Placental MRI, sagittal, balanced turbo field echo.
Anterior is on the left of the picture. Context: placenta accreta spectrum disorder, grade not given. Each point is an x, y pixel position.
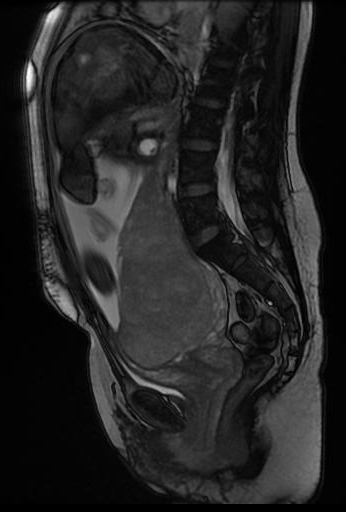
Position of the fetal trunk: (84, 76).
Position of the maternal vertebral body: (222, 78) and (204, 123).
Position of the cervix: (225, 372).
Position of the subcutaneous fat: (278, 417).